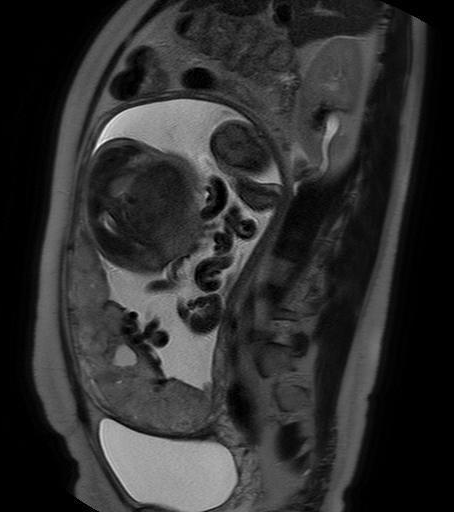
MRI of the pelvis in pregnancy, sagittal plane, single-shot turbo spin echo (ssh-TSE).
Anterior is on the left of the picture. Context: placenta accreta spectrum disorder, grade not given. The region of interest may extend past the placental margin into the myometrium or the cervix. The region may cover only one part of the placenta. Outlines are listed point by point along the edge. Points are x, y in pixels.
The placental region of interest is at most about 30% as thick as it is long. From top to bottom the region covers roughly 45% of the picture.
Placental region of interest: outline (77, 210) (106, 284) (105, 305) (120, 309) (120, 331) (150, 354) (159, 382) (203, 393) (212, 389) (214, 416) (202, 429) (179, 435) (117, 420) (81, 384) (65, 298) (65, 251).